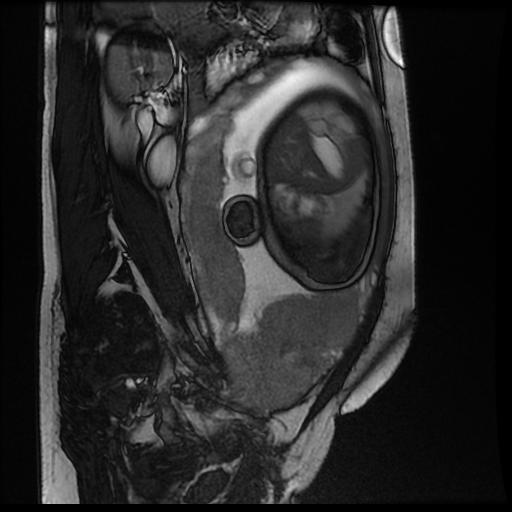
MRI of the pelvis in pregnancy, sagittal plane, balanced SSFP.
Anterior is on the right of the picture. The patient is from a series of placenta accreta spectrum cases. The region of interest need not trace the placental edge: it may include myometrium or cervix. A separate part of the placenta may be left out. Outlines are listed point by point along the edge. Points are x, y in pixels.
- The placental region of interest takes up about 8% of the picture's area.
- It spans about 60% of the picture's height.
Position of the placental region of interest: outline 227,111 195,131 181,162 180,235 233,401 254,413 274,413 310,390 350,342 361,312 356,289 290,296 270,304 253,330 239,332 239,271 220,223.